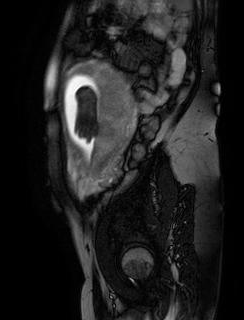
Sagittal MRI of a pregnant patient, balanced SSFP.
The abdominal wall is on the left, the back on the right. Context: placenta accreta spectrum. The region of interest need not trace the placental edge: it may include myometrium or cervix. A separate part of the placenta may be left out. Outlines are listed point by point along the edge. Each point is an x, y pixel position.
- The placenta accreta region of interest takes up about 7% of the picture's area.
Position of the placenta accreta region of interest: outline (97, 59) (111, 65) (125, 78) (133, 96) (136, 124) (130, 139) (121, 150) (118, 182) (105, 186) (96, 194) (81, 198) (69, 180) (68, 138) (91, 166) (99, 131) (100, 92) (92, 75) (67, 73) (76, 63).